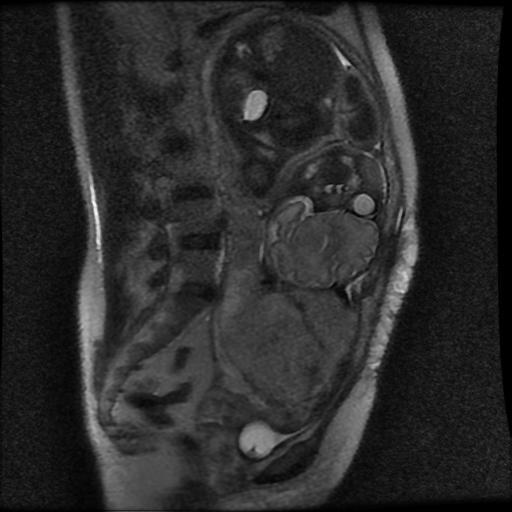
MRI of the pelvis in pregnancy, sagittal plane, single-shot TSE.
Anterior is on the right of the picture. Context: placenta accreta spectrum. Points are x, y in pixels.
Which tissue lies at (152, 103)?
Maternal vertebral body.
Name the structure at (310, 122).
Fetal trunk.
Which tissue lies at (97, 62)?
Paraspinal muscle.
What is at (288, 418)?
Myometrium.
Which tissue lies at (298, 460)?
Pubic bone.